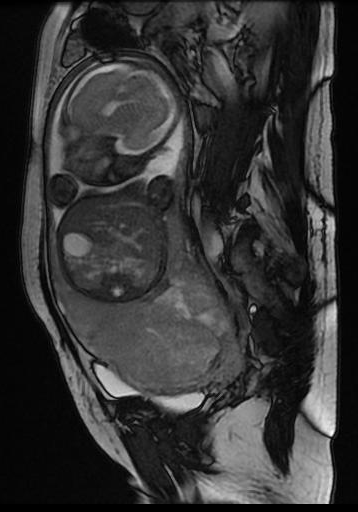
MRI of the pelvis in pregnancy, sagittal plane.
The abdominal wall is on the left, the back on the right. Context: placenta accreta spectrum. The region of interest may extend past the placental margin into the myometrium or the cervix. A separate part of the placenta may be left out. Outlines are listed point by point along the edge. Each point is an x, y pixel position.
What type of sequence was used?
Balanced turbo field echo.
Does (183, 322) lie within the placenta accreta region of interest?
Yes, it lies within the region.
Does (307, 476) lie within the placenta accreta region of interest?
No, it is outside.
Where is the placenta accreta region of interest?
Placenta accreta region of interest: outline (183, 150) (188, 239) (223, 300) (244, 366) (217, 393) (151, 397) (117, 379) (70, 331) (50, 272) (48, 220) (57, 265) (79, 294) (111, 304) (147, 296) (169, 264) (164, 217).